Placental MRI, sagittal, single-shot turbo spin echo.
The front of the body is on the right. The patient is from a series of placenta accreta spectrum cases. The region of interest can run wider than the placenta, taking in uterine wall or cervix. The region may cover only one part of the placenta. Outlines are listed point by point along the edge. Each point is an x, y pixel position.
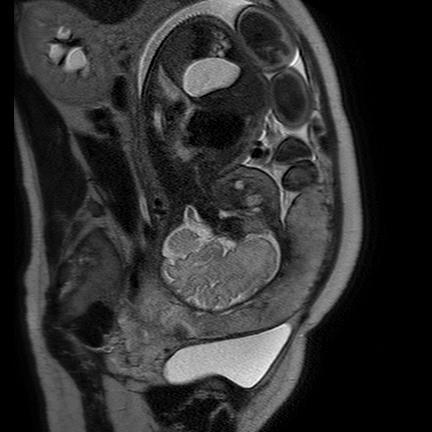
Measurements: From top to bottom the placental region of interest covers roughly 35% of the picture. It takes up about 5% of the picture's area.
Placental region of interest: outline (324, 185) (304, 193) (294, 206) (288, 219) (290, 263) (262, 303) (231, 314) (201, 316) (189, 312) (163, 291) (151, 266) (135, 297) (139, 322) (160, 333) (193, 340) (268, 328) (290, 316) (312, 292) (329, 259) (333, 221) (330, 196).